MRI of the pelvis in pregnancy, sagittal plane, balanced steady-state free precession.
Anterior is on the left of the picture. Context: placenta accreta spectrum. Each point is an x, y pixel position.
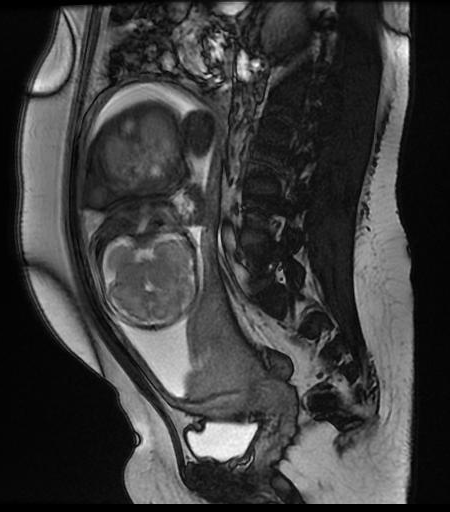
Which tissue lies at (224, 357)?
Placenta.
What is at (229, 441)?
Maternal bladder.
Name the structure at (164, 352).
Amniotic fluid.
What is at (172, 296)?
Fetal brain.
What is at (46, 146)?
Subcutaneous fat.